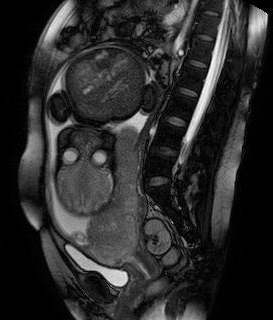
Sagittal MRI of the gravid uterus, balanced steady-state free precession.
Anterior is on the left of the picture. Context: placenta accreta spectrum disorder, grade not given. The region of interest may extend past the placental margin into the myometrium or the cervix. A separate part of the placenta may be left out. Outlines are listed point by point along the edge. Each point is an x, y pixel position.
The placenta accreta region of interest is at most about 35% as thick as it is long. From top to bottom the region covers roughly 45% of the picture.
{"placenta accreta region of interest": "outline 126,127 134,127 139,132 150,130 141,162 141,188 146,201 141,234 159,265 150,278 138,278 120,268 102,265 78,246 89,244 88,229 92,216 108,210 115,201 118,191 117,137"}